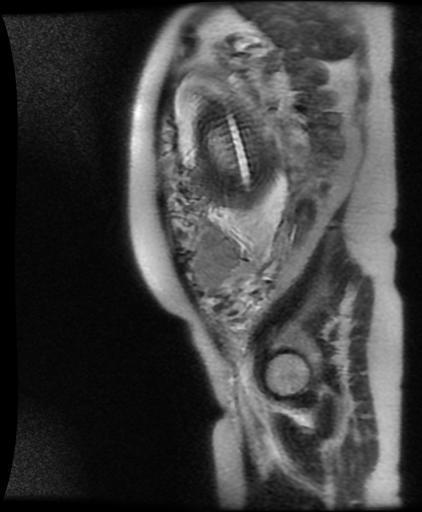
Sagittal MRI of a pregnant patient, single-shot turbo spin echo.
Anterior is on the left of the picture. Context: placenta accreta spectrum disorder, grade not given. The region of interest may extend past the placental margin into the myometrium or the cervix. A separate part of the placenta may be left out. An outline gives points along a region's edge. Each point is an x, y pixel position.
Region of interest for placenta accreta: outline 181,214 212,223 239,254 265,264 284,218 287,241 280,266 266,297 249,319 236,324 214,315 191,292 176,241 175,220.
Measurements: From top to bottom the region covers roughly 20% of the picture. It fills about 3% of the picture.